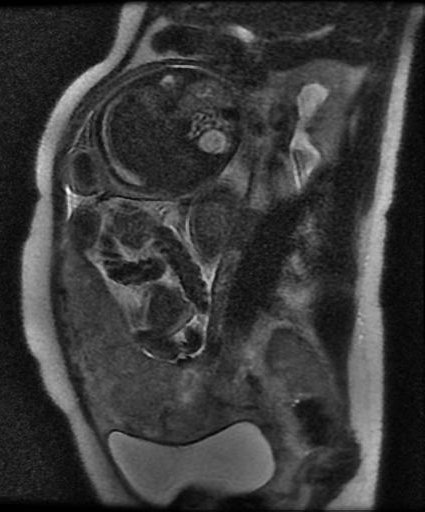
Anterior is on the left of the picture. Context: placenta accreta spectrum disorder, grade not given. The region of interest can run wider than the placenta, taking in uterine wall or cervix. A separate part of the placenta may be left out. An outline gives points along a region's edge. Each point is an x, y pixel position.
Sagittal MRI of the gravid uterus, single-shot turbo spin echo (ssh-TSE).
Measurements: At its thickest the placenta accreta region of interest measures about 35% of its long extent. From top to bottom the region covers roughly 40% of the picture.
Position of the placenta accreta region of interest: outline (69, 247) (99, 277) (144, 355) (177, 362) (203, 354) (223, 382) (245, 389) (254, 420) (171, 444) (125, 432) (88, 409) (57, 315) (56, 279).